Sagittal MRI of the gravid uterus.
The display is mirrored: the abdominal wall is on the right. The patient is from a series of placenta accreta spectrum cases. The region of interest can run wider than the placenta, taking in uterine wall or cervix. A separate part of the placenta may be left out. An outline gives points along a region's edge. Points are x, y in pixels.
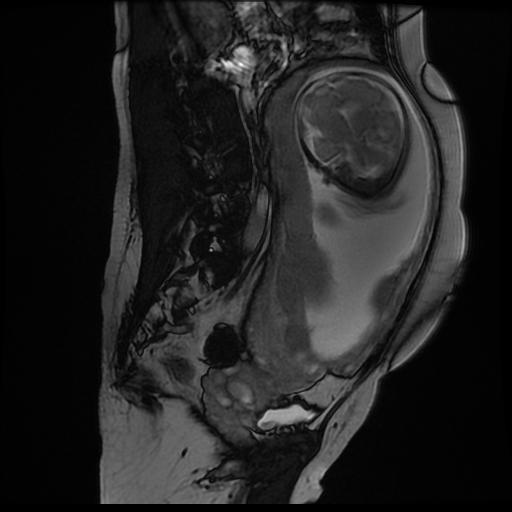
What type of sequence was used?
Balanced SSFP.
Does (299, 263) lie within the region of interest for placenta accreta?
Yes.
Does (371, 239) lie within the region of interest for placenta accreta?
No, it lies outside the region.
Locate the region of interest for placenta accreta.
Region of interest for placenta accreta: outline (301, 73) (295, 74) (264, 111) (274, 224) (244, 326) (252, 372) (265, 392) (275, 394) (314, 384) (326, 371) (344, 375) (355, 370) (380, 337) (410, 279) (410, 256) (404, 269) (376, 285) (378, 317) (360, 344) (336, 360) (316, 356) (303, 297) (320, 296) (326, 265) (313, 236) (311, 195) (289, 120) (289, 101).